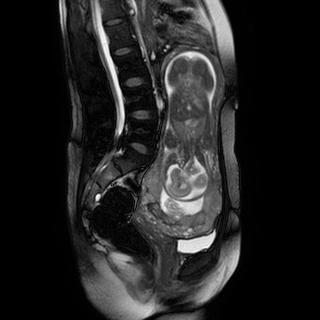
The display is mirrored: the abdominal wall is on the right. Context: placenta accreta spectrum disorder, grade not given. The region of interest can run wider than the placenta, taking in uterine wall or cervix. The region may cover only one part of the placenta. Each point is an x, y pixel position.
Sagittal MRI of a pregnant patient, balanced turbo field echo.
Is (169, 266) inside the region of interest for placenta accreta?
No, it lies outside the region.
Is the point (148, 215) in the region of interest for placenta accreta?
Yes, it lies within the region.